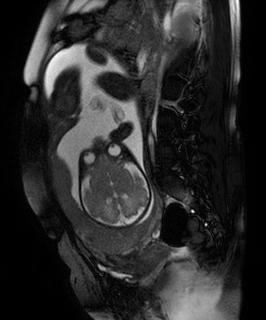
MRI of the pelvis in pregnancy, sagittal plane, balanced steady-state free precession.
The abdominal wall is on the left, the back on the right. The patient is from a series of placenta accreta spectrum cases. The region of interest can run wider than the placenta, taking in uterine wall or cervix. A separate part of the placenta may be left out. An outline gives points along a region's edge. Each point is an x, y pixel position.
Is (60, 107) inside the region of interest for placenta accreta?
No.
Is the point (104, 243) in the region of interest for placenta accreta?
Yes.
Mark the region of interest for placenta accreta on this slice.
Region of interest for placenta accreta: outline 55,155 68,170 71,197 78,208 91,221 104,227 124,229 142,223 153,209 155,192 157,193 161,200 161,211 151,235 155,241 170,247 164,260 146,275 137,277 112,270 92,255 74,233 72,224 54,192 51,160.